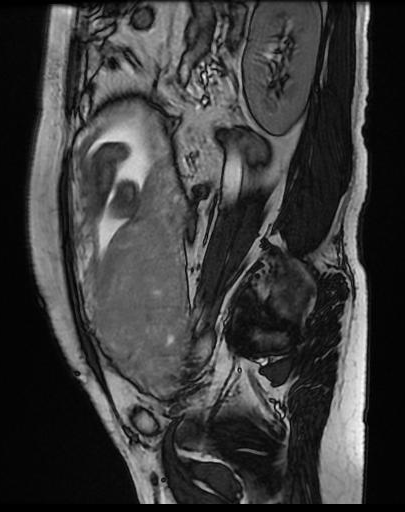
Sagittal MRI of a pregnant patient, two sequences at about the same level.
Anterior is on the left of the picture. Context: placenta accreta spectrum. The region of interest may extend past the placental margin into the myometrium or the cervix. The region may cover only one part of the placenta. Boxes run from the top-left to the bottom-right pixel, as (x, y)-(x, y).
Image 1, balanced steady-state free precession: placenta accreta region of interest, box (95, 155)-(189, 388).
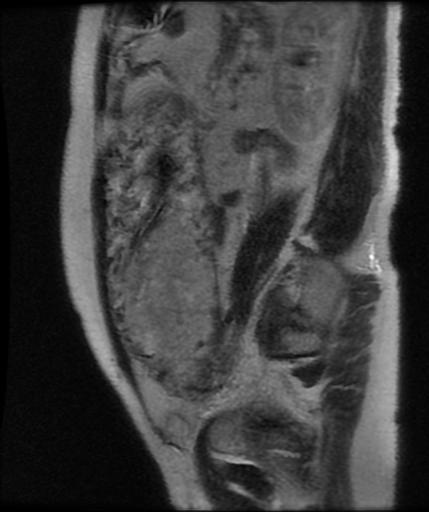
Image 2, single-shot turbo spin echo (ssh-TSE): region of interest, box (111, 169)-(219, 388).